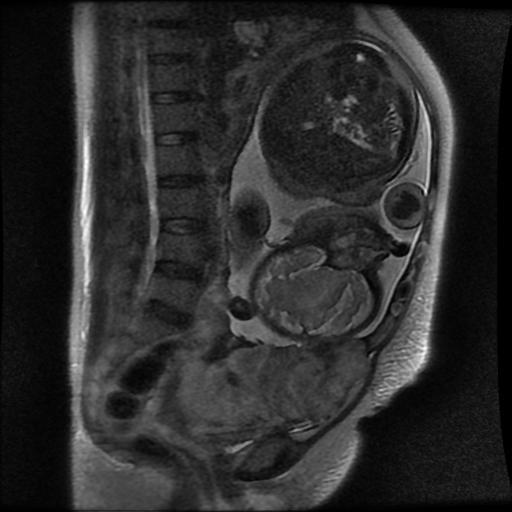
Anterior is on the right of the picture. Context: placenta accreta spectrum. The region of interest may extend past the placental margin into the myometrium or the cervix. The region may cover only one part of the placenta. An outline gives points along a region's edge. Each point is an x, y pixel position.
Placental MRI, sagittal, single-shot turbo spin echo.
Placental region of interest: outline (224, 261) (209, 272) (191, 305) (190, 325) (153, 386) (151, 428) (221, 445) (275, 428) (295, 433) (328, 420) (366, 371) (367, 336) (292, 345) (233, 334).
The region spans about 35% of the picture's height.